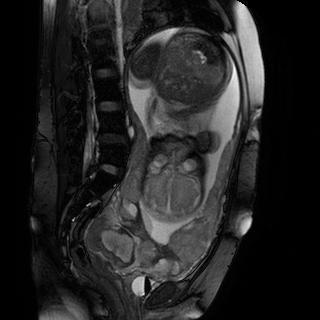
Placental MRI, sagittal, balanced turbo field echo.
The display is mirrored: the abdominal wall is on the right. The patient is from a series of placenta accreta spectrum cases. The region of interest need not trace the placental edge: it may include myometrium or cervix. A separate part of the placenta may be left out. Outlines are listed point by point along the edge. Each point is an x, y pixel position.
- The region of interest for placenta accreta takes up about 9% of the picture's area.
- It spans about 55% of the picture's height.
Position of the region of interest for placenta accreta: outline 134,112 133,153 113,195 91,220 89,246 102,275 147,274 159,282 171,282 185,277 201,260 222,223 237,125 219,158 204,215 177,230 163,245 150,238 142,223 139,200 147,140.